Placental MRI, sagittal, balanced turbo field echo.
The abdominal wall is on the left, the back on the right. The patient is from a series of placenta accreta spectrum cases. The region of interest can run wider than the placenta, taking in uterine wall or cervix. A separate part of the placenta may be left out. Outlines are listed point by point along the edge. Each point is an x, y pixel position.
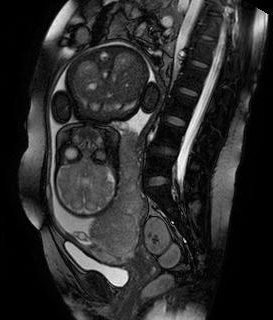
Position of the placenta accreta region of interest: outline 129,133 145,136 138,180 148,204 142,247 161,269 140,282 131,277 127,267 105,263 82,247 92,244 91,227 117,199 121,189 121,144.
- The region is at most about 35% as thick as it is long.